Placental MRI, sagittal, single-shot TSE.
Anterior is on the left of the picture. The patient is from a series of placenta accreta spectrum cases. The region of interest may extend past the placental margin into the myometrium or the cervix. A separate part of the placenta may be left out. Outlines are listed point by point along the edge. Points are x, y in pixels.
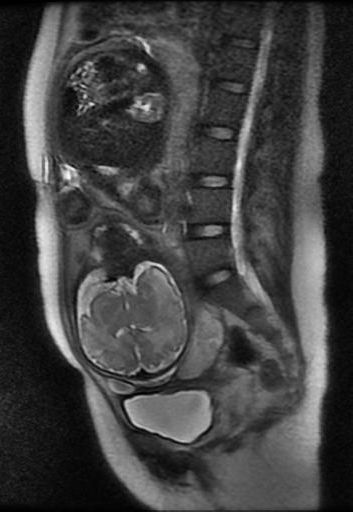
Position of the placental region of interest: outline 148,34 173,35 193,45 202,65 201,98 187,136 189,166 180,215 185,264 204,303 218,310 222,329 219,354 211,376 202,381 176,382 191,354 194,319 186,292 169,258 164,233 175,91 169,69 154,55.
- The region takes up about 5% of the picture's area.